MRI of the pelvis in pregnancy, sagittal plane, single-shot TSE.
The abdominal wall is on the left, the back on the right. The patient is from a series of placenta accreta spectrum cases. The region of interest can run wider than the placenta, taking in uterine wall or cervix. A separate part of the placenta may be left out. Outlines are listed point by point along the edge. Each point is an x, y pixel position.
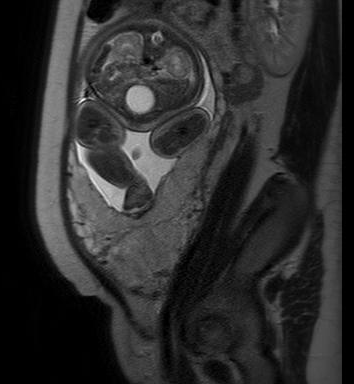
Position of the placenta accreta region of interest: outline (222, 122) (203, 177) (203, 213) (161, 292) (151, 294) (121, 283) (70, 227) (64, 191) (71, 167) (76, 163) (83, 168) (107, 205) (135, 218) (153, 206) (179, 157).
The region fills about 8% of the picture.